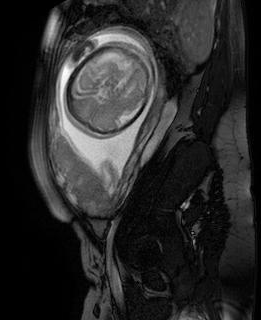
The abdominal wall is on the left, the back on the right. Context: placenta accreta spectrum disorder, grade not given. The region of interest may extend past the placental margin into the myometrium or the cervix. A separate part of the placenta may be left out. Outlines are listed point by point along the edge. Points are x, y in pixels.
Sagittal MRI of the gravid uterus, balanced SSFP.
Position of the placental region of interest: outline (58, 134) (63, 134) (75, 158) (84, 164) (116, 202) (114, 212) (109, 216) (90, 214) (64, 193) (53, 174) (49, 154) (54, 136).
The region takes up about 3% of the picture's area. From top to bottom the region covers roughly 25% of the picture.